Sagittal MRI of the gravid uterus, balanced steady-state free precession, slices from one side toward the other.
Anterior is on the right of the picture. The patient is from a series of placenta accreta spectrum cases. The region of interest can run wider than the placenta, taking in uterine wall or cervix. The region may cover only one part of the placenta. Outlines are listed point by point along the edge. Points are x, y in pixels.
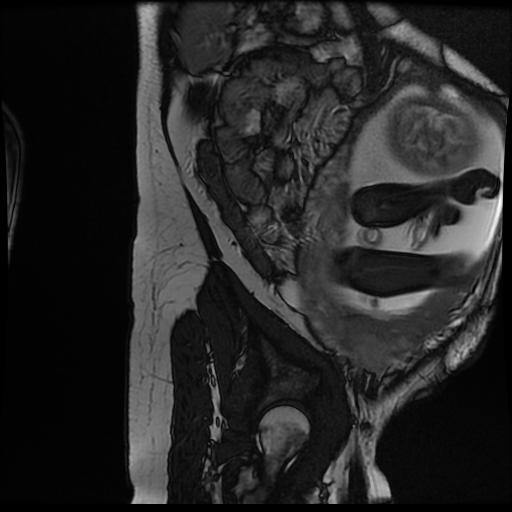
Image 1: placenta accreta region of interest, outline 342,149 320,170 304,208 298,282 311,326 325,343 368,369 396,369 447,337 473,311 484,264 454,288 394,318 364,317 341,306 320,277 340,220.
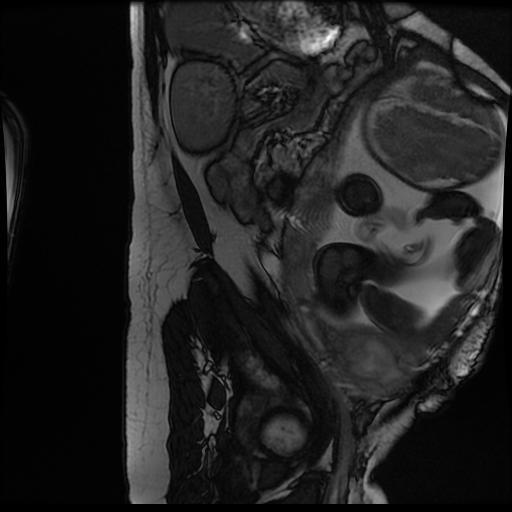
Image 2: region of interest, outline 337,141 309,168 289,205 281,243 283,296 302,337 330,367 334,384 380,393 402,385 462,332 469,322 474,295 452,303 409,340 383,335 378,328 325,322 313,301 313,275 337,186.
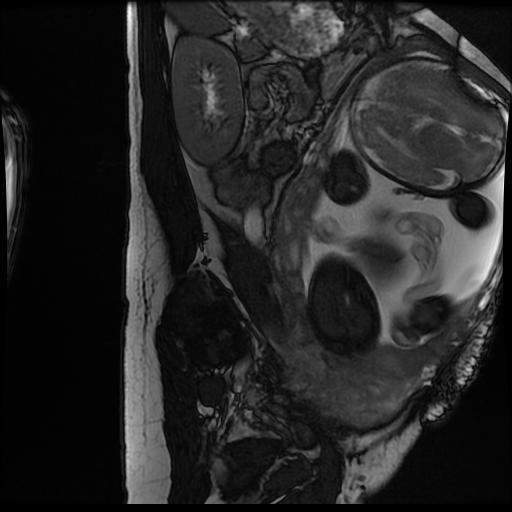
Image 3: region of interest, outline 318,161 300,164 282,199 272,237 288,373 323,418 367,432 395,411 455,351 476,317 409,354 378,351 371,357 341,363 321,354 307,333 295,294 295,257 318,180.
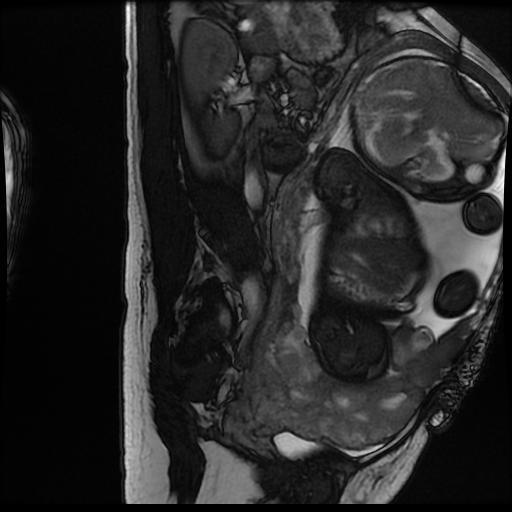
Image 4: region of interest, outline 273,272 234,416 260,435 292,431 307,439 322,438 340,448 361,448 395,435 426,394 446,377 480,312 458,323 388,380 374,387 339,386 318,373 285,281.
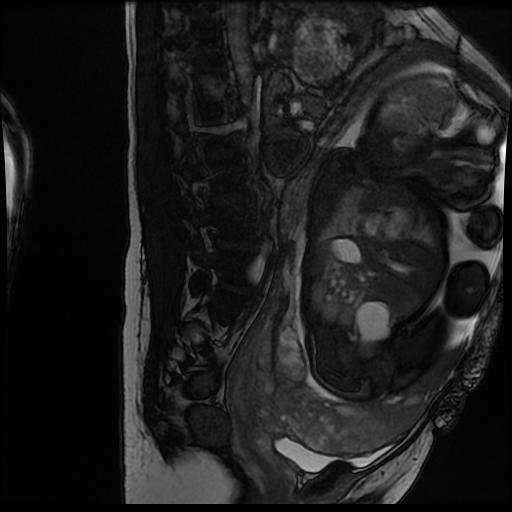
Image 5: region of interest, outline 294,235 239,344 229,380 236,424 255,440 279,438 324,454 367,457 411,428 454,372 465,343 431,373 379,400 354,406 317,397 307,382 291,300.
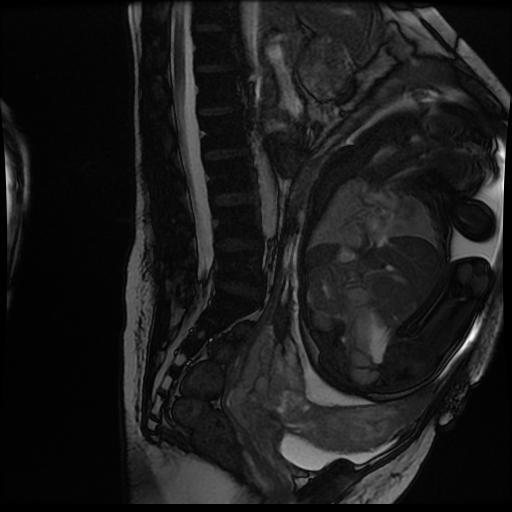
Image 6: region of interest, outline 281,288 231,374 231,419 250,438 288,434 325,449 367,452 390,445 431,408 442,383 370,407 313,407 300,388 288,292.
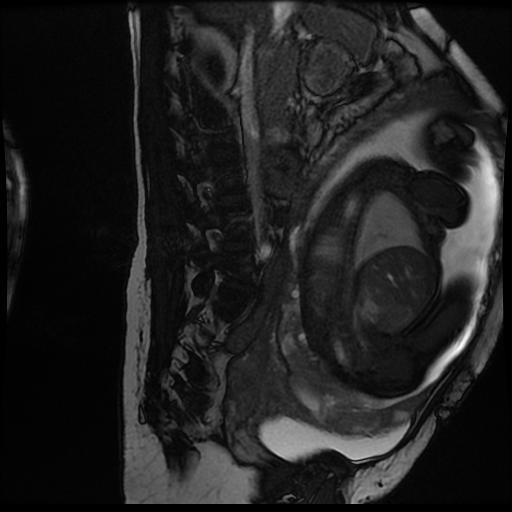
Image 7: region of interest, outline 292,252 275,276 267,313 227,372 230,391 248,419 279,415 331,436 382,437 420,412 435,390 383,406 324,378 304,347.
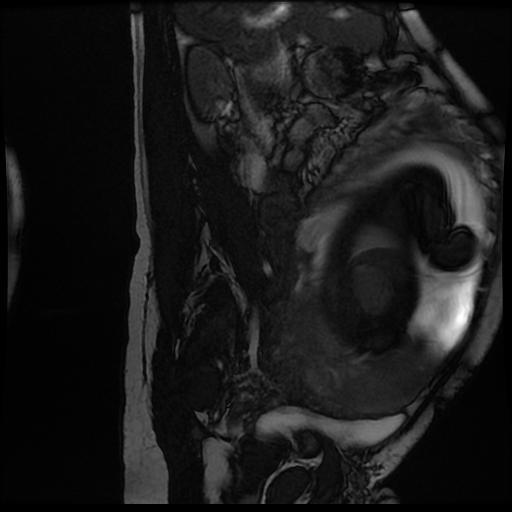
Image 8: region of interest, outline 293,256 279,307 263,335 266,374 278,393 328,416 382,419 427,389 449,357 436,355 420,363 406,357 358,358 343,350 318,321 303,272.
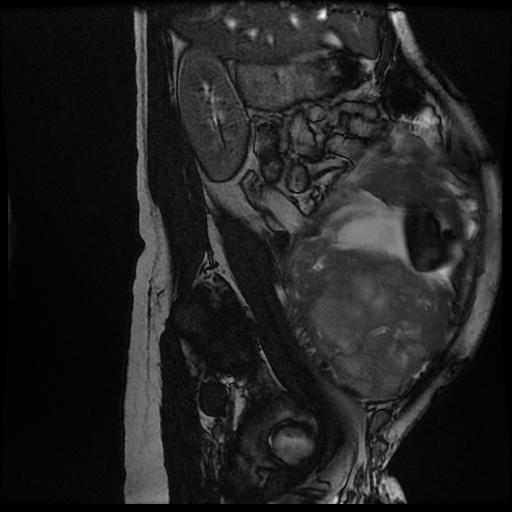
Image 9: region of interest, outline 308,237 294,248 292,320 341,392 359,402 388,402 461,331 460,302 395,257 344,253.
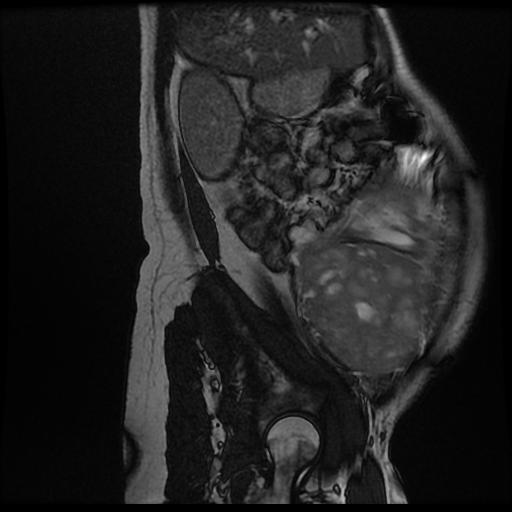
Image 10: region of interest, outline 355,239 306,239 292,253 298,302 322,346 369,380 399,370 425,346 446,312 451,270 426,253.